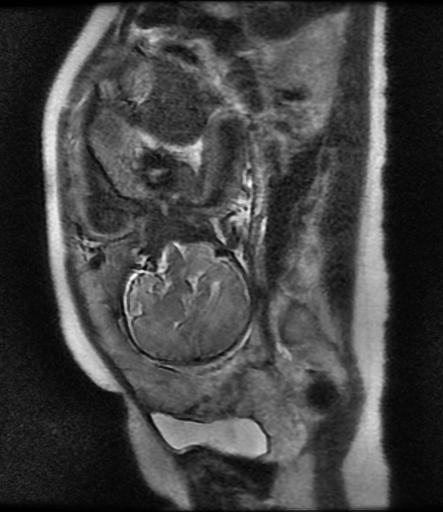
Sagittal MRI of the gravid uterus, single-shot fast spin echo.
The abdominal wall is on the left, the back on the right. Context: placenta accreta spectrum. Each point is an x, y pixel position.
Position of the fetal trunk: (195, 122).
Position of the iliopsoas muscle: (302, 169).
Position of the fetal brain: (138, 291).
Position of the cervix: (271, 391).
Position of the gluteal muscle: (330, 437).